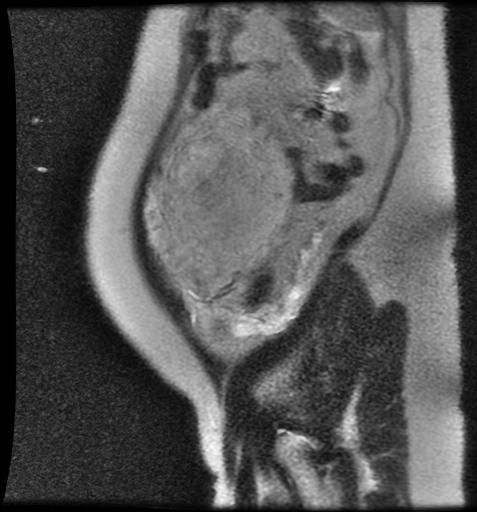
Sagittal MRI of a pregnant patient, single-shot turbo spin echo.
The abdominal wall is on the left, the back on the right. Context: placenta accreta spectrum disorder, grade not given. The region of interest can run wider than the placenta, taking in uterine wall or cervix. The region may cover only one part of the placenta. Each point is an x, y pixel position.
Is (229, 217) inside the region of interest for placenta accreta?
Yes, it is inside.
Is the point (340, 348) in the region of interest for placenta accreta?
No, it lies outside the region.